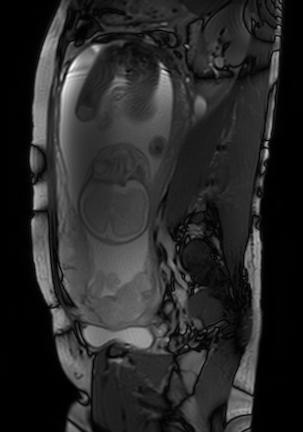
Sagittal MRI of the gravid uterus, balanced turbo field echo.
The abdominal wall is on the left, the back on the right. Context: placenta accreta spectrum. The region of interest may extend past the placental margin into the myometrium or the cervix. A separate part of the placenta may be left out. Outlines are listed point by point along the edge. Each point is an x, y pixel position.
Position of the placenta accreta region of interest: outline 71,210 92,258 86,285 90,296 115,297 125,284 147,269 150,252 158,261 163,289 154,311 156,321 114,330 81,319 77,302 62,284 64,276 58,257 59,242.
- The region spans about 30% of the picture's height.
- It takes up about 4% of the picture's area.